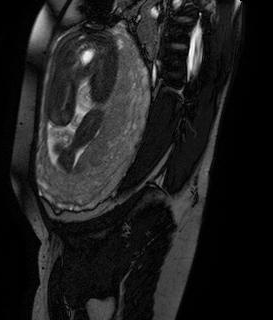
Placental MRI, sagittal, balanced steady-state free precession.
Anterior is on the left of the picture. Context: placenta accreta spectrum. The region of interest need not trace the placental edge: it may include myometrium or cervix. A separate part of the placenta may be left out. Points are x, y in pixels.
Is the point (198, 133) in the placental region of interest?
No.
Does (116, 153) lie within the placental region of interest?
Yes, it lies within the region.
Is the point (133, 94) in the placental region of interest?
Yes.